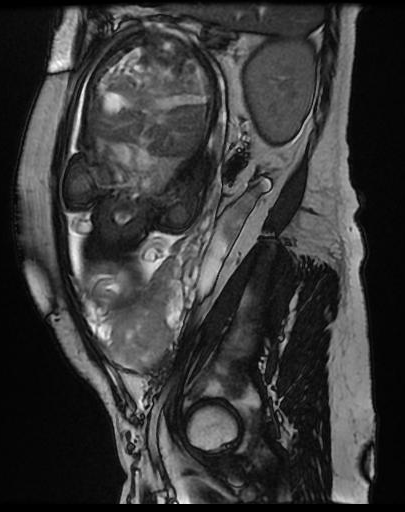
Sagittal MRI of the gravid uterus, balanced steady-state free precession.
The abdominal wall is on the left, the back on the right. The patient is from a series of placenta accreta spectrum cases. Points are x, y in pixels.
Position of the maternal kidney: (280, 79).
Position of the hip bone: (274, 275) and (245, 369).
Position of the placenta: (154, 300) and (131, 351).
Position of the gluteal muscle: (302, 384) and (305, 467).
Position of the subcutaneous fat: (347, 399).
Position of the iliopsoas muscle: (177, 418).